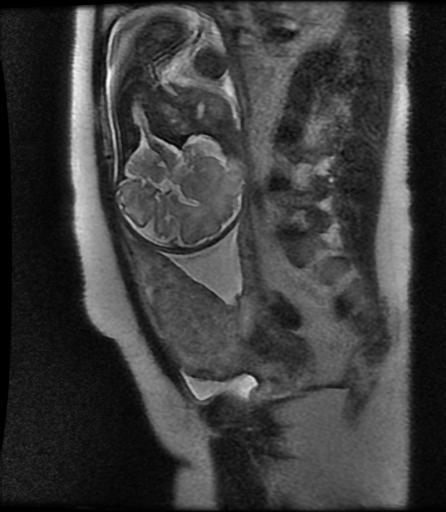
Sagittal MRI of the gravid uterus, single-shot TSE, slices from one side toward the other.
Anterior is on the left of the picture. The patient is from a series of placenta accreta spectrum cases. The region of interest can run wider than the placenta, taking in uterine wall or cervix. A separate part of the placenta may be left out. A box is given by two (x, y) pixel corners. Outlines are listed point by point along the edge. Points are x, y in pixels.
Image 1: placenta accreta region of interest, outline (248, 210) (267, 311) (277, 327) (305, 344) (302, 363) (293, 374) (277, 377) (246, 370) (218, 379) (183, 371) (145, 298) (128, 240) (235, 306) (242, 287) (239, 236).
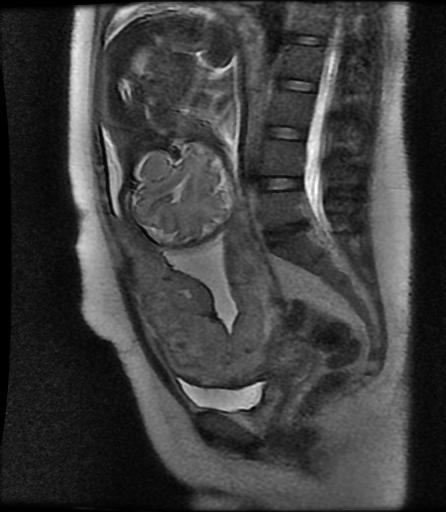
Image 2: region of interest, outline (242, 192) (288, 325) (304, 350) (304, 363) (295, 371) (272, 373) (233, 390) (196, 385) (178, 375) (164, 356) (120, 253) (113, 215) (171, 268) (206, 290) (216, 321) (231, 334) (241, 310) (233, 291) (228, 250).
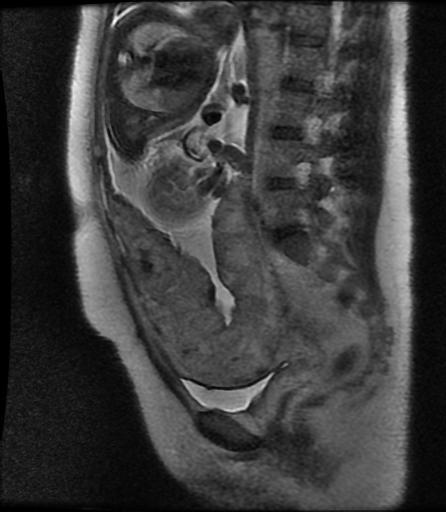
Image 3: region of interest, outline (245, 172) (246, 200) (286, 313) (284, 336) (276, 360) (256, 381) (205, 385) (177, 372) (158, 347) (112, 234) (107, 195) (109, 187) (206, 272) (212, 310) (230, 324) (235, 298) (220, 273) (215, 218).
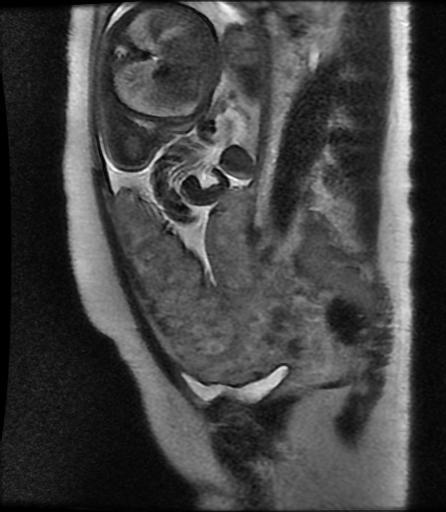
Image 4: region of interest, box (112, 185)-(296, 385).
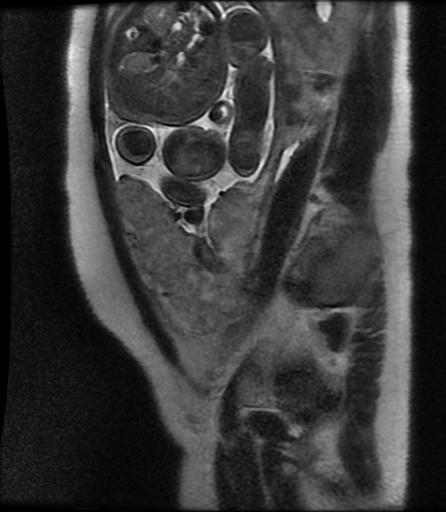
Image 5: region of interest, box (118, 177)-(269, 336).
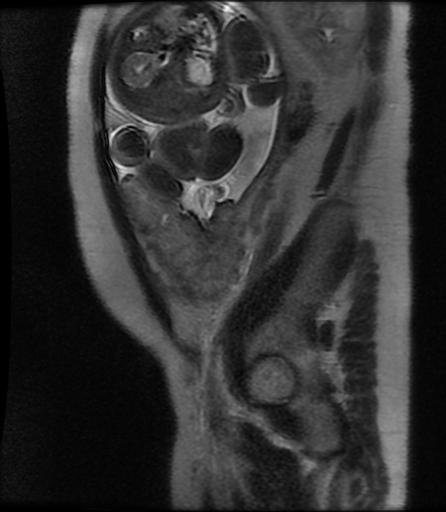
Image 6: region of interest, box (121, 178)-(256, 298).
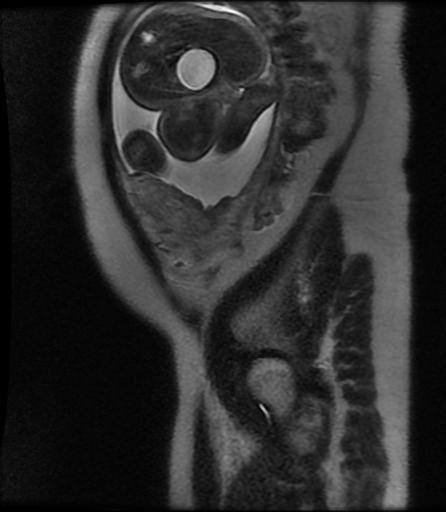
Image 7: region of interest, outline (130, 175) (172, 186) (207, 209) (242, 196) (255, 178) (254, 199) (235, 253) (199, 270) (178, 268) (151, 241) (135, 211) (126, 189).